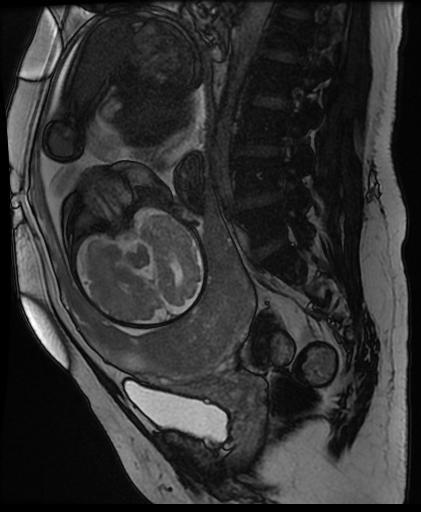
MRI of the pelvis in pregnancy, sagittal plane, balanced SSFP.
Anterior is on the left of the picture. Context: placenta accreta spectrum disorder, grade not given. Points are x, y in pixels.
Fetal trunk: (107, 49) and (183, 78).
Maternal vertebral body: (260, 125).
Placenta: (217, 233) and (223, 310).
Fetal brain: (109, 269).
Subcutaneous fat: (381, 297) and (356, 471).